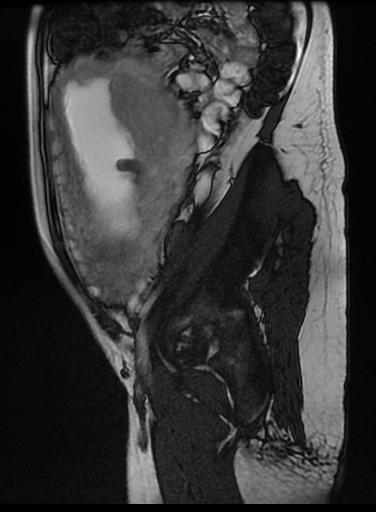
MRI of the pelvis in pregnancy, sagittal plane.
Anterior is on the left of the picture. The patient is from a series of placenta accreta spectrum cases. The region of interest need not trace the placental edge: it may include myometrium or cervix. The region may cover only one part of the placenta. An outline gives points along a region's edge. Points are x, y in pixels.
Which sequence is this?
Balanced SSFP.
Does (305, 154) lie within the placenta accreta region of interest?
No, it lies outside the region.
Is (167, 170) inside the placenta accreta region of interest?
Yes, it lies within the region.
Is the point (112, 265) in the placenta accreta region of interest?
No, it is outside.
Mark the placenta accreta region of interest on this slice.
Placenta accreta region of interest: outline 139,57 161,74 192,117 191,175 161,238 160,259 140,235 137,199 143,158 110,93 114,71.